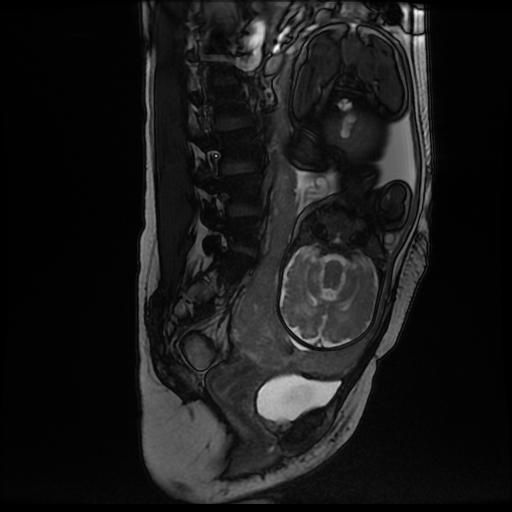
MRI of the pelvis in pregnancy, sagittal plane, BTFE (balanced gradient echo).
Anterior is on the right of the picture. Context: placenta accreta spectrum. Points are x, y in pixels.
Position of the maternal vertebral body: (241, 144) and (242, 230).
Position of the fetal limb: (377, 219).
Position of the cervix: (239, 375).
Position of the maternal bladder: (283, 402).